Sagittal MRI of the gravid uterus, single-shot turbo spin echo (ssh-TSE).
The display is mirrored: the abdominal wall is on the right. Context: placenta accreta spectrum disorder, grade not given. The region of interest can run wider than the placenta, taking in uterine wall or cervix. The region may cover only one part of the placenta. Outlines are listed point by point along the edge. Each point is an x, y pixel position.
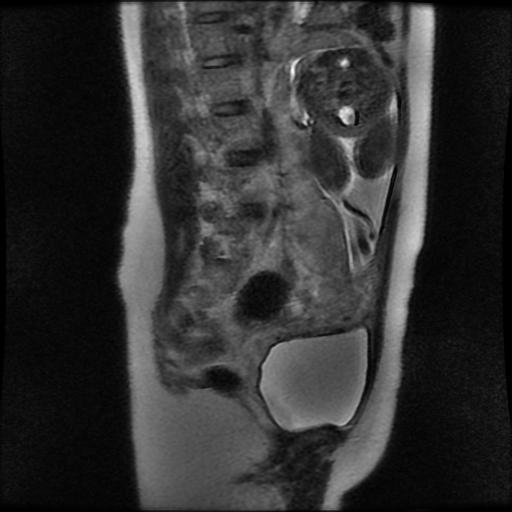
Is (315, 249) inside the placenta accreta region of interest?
Yes.
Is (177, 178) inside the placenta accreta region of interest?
No, it is outside.
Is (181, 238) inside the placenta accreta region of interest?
No, it is outside.
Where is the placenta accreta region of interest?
Placenta accreta region of interest: outline 354,33 303,33 273,79 270,109 286,206 289,270 284,308 287,328 305,334 348,328 365,315 347,267 335,209 314,185 305,166 289,104 288,66 304,53 352,44 360,37.